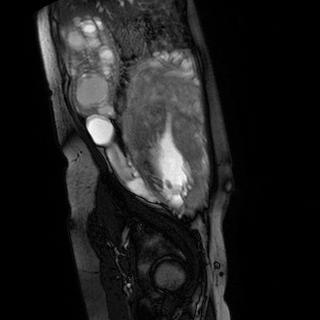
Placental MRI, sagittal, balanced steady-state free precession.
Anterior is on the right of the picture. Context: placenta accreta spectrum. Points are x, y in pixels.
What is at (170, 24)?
Maternal bowel.
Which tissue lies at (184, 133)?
Placenta.
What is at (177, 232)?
Iliopsoas muscle.
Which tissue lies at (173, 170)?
Amniotic fluid.